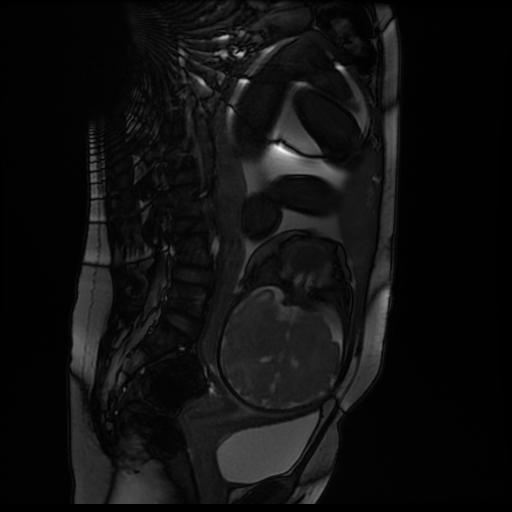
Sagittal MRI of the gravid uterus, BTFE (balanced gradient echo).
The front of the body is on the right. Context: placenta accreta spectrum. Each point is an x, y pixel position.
{"maternal vertebral body": "(172, 133)", "amniotic fluid": "(281, 158)", "placenta": "(370, 234)", "fetal brain": "(247, 316) and (307, 338)", "rectum or sigmoid colon": "(176, 377)", "cervix": "(205, 421)"}